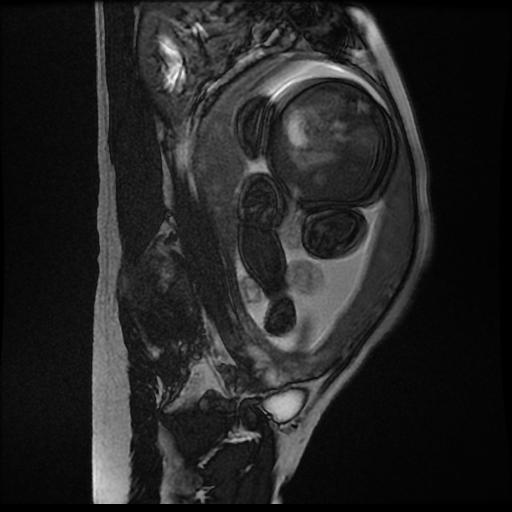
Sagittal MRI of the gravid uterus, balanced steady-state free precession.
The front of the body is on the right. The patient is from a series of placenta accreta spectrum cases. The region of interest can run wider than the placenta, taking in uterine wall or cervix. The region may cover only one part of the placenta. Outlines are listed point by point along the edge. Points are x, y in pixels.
- The placenta accreta region of interest fills about 6% of the picture.
Position of the placenta accreta region of interest: outline 294,58 264,59 226,89 207,113 195,147 198,181 241,324 243,342 261,384 277,388 324,373 358,340 400,280 412,248 412,174 406,147 369,273 330,339 317,354 298,356 281,351 263,336 243,306 234,266 237,239 235,204 241,174 231,125 241,103 255,88 271,72.